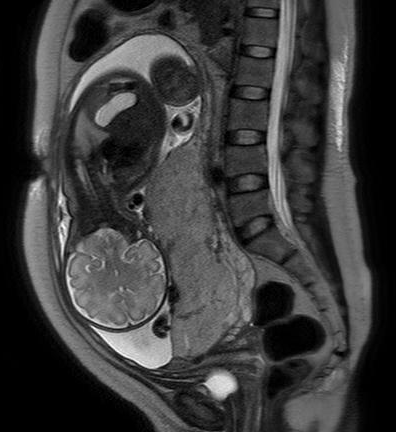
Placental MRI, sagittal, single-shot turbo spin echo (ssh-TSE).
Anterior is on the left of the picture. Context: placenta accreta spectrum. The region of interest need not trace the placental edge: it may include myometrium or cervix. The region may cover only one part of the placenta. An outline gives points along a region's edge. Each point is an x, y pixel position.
Measurements: The placental region of interest takes up about 10% of the picture's area. At its thickest the region measures about 30% of its long extent.
Placental region of interest: outline 207,130 213,190 228,233 256,274 249,321 237,338 258,332 264,371 254,376 229,369 159,376 174,358 173,307 181,294 148,220 145,194 169,154.